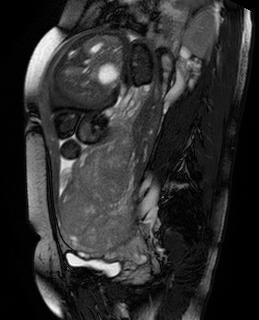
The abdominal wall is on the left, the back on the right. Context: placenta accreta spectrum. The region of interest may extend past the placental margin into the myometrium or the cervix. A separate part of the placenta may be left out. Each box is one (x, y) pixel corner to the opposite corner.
Sagittal MRI of a pregnant patient, balanced SSFP.
- The placental region of interest takes up about 11% of the picture's area.
Placental region of interest: box (55, 120) to (155, 259).